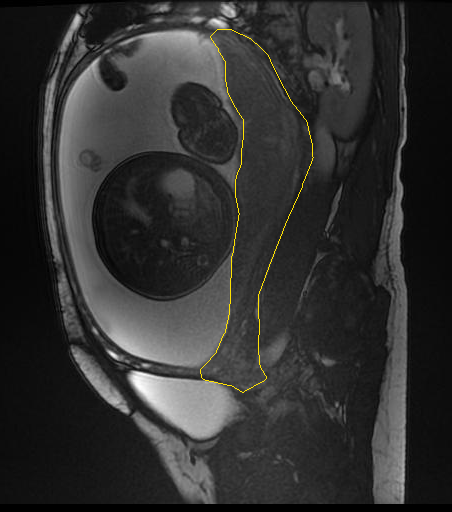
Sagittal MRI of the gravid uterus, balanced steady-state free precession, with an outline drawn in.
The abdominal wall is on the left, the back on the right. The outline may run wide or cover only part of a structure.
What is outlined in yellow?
The placental region of interest. From top to bottom the region covers roughly 70% of the picture.